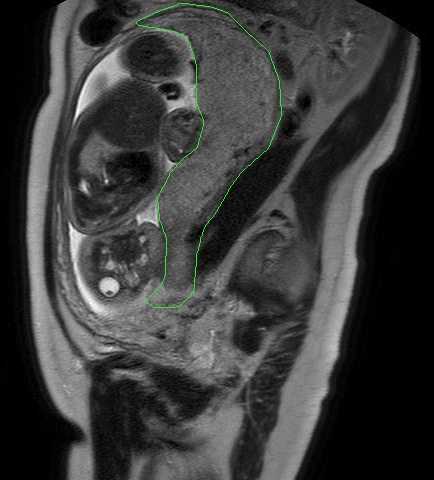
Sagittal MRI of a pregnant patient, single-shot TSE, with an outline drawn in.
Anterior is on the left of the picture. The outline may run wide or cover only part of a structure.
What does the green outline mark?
The placental region of interest. From top to bottom the region covers roughly 60% of the picture.